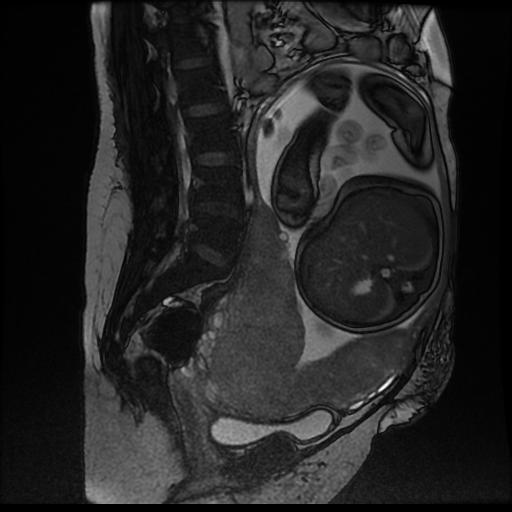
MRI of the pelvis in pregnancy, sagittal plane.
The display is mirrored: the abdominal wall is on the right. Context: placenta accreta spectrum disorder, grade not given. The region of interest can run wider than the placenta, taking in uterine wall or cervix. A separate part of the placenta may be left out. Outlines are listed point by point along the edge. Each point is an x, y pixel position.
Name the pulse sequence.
Balanced steady-state free precession.
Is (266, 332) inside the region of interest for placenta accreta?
Yes.
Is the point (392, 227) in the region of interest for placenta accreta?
No, it lies outside the region.
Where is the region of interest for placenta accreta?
Region of interest for placenta accreta: outline (261, 201) (254, 201) (251, 233) (233, 279) (195, 350) (172, 370) (174, 388) (208, 422) (221, 415) (281, 425) (319, 404) (353, 413) (401, 375) (413, 354) (412, 336) (408, 329) (382, 332) (333, 356) (293, 365) (303, 339) (294, 280) (278, 221).